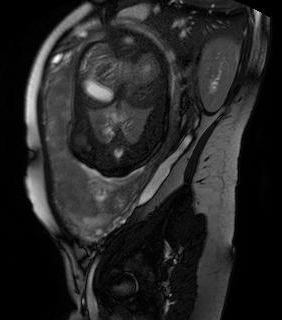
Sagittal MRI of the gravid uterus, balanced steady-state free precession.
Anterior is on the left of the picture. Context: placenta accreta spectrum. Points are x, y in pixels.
Fetal trunk: (157, 89).
Placenta: (55, 109) and (131, 192).
Iliopsoas muscle: (145, 238).
Gluteal muscle: (183, 286).
Hip bone: (149, 296).